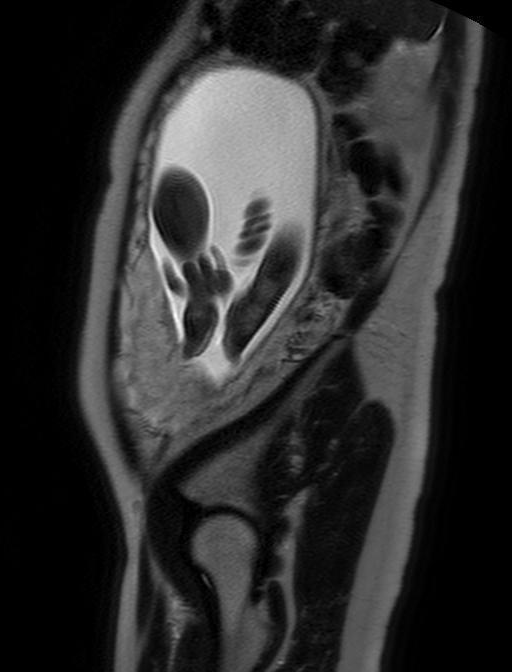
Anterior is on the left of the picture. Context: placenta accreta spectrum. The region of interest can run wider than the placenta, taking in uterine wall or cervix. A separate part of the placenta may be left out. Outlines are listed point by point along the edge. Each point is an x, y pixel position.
Sagittal MRI of a pregnant patient.
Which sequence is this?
Single-shot fast spin echo.
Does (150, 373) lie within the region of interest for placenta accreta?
Yes.
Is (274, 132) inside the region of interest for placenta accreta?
No.
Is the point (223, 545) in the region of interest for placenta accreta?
No, it is outside.
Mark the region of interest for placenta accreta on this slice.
Region of interest for placenta accreta: outline 142,236 171,348 217,385 245,387 224,413 193,429 156,433 131,419 119,384 114,309 129,247.